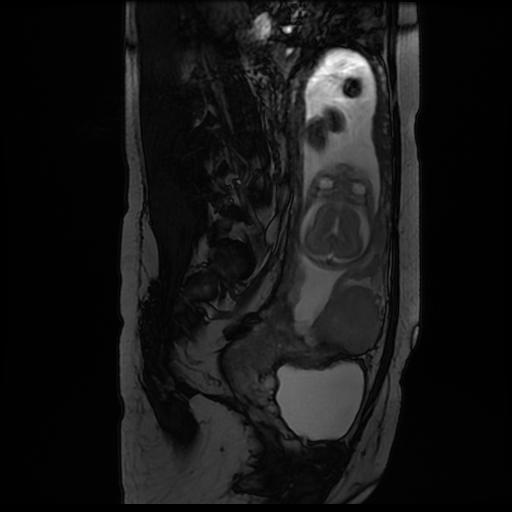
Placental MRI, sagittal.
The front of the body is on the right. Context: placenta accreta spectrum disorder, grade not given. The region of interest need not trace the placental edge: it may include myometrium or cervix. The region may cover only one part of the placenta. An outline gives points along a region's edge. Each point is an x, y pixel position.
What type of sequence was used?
BTFE (balanced gradient echo).
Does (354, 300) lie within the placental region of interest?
Yes.
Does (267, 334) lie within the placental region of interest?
Yes, it is inside.
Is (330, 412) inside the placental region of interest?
No, it lies outside the region.
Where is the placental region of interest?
Placental region of interest: outline 298,150 284,155 282,229 274,279 263,304 227,344 220,366 236,395 270,412 278,412 274,376 279,366 331,368 348,357 366,354 376,343 386,313 386,211 375,223 371,262 339,279 310,326 319,346 305,342 295,328 292,315 303,274 296,258 295,236 301,177.